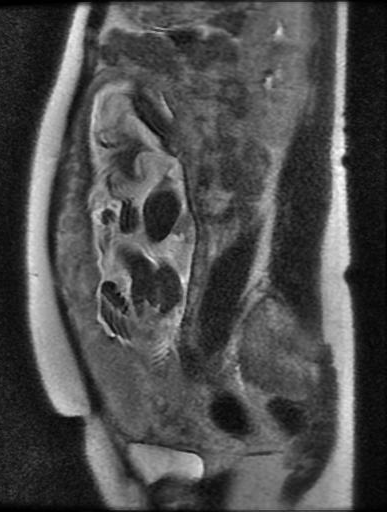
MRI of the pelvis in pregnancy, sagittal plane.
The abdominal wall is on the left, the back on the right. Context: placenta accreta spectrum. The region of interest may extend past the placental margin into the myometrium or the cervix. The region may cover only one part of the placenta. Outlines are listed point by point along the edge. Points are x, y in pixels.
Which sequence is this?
Single-shot turbo spin echo.
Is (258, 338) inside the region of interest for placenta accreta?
No.
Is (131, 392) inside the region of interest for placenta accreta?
Yes, it is inside.
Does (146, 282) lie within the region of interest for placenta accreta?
No, it lies outside the region.
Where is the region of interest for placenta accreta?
Region of interest for placenta accreta: outline 75,244 92,249 97,316 140,367 163,379 175,346 181,375 203,396 204,420 217,431 217,452 180,451 118,430 86,374 62,297 58,257.